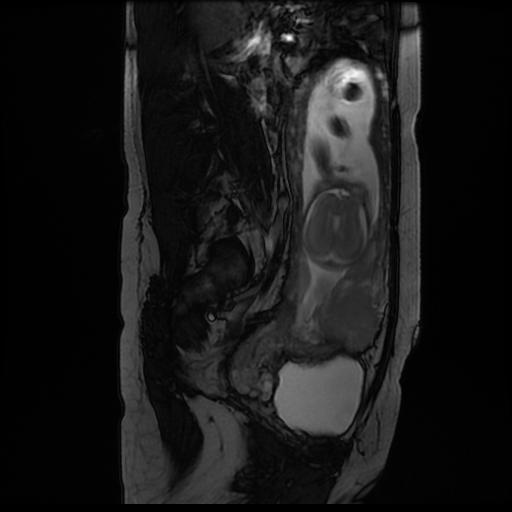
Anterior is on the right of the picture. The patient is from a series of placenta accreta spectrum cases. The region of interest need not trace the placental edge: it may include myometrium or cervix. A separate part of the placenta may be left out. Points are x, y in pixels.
Placental MRI, sagittal, BTFE (balanced gradient echo).
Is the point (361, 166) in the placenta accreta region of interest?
No.
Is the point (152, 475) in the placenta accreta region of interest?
No, it lies outside the region.
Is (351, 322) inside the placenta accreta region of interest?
Yes, it lies within the region.